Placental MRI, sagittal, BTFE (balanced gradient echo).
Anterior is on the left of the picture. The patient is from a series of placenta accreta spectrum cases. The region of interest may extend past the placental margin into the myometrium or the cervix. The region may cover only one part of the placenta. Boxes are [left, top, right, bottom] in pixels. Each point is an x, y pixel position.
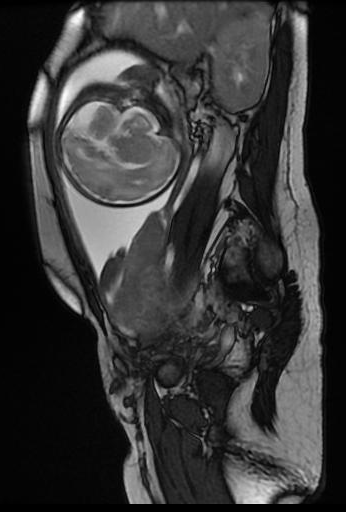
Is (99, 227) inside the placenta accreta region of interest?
No, it lies outside the region.
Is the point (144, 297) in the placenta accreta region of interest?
Yes.
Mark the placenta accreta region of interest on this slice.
Placenta accreta region of interest: box [105, 212, 173, 338].